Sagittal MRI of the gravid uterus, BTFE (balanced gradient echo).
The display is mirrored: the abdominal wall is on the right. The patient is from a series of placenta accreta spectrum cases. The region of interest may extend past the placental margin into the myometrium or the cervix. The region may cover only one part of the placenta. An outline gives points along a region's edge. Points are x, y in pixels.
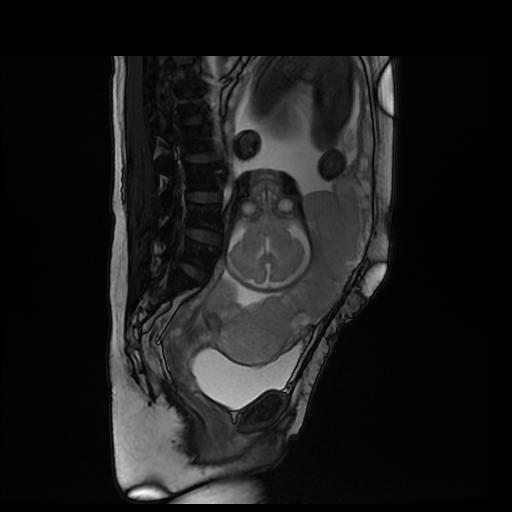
Position of the region of interest for placenta accreta: outline (364, 157) (335, 191) (305, 199) (315, 260) (292, 292) (241, 307) (231, 283) (216, 271) (172, 311) (160, 340) (175, 373) (187, 377) (204, 346) (260, 368) (289, 350) (341, 297) (370, 229) (372, 163).
The region is at most about 20% as thick as it is long.